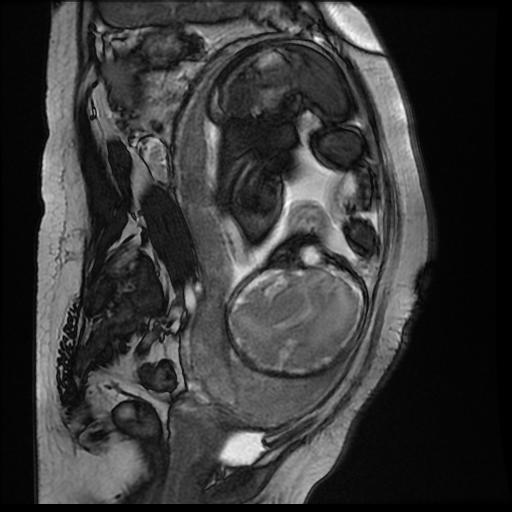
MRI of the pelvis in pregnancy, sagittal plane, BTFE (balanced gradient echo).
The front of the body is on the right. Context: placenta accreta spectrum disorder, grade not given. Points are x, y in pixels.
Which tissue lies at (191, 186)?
Placenta.
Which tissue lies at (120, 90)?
Maternal bowel.
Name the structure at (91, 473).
Subcutaneous fat.
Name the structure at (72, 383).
Gluteal muscle.
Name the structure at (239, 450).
Maternal bladder.